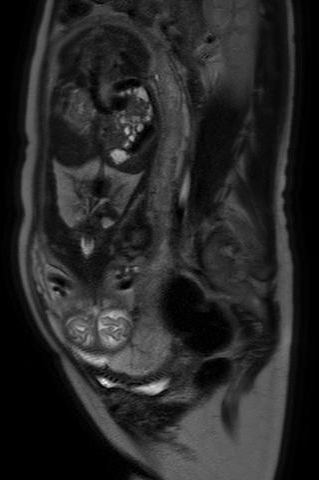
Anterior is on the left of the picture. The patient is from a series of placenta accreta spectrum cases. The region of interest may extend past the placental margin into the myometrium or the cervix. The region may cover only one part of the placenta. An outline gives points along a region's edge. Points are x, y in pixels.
Sagittal MRI of the gravid uterus, single-shot fast spin echo.
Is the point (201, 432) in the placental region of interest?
No, it lies outside the region.
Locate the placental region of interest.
Placental region of interest: outline 167,50 187,99 189,135 175,216 172,272 161,285 160,320 169,348 165,368 160,375 141,385 123,384 99,370 114,362 135,330 140,278 159,248 160,197 168,144 161,62 162,53.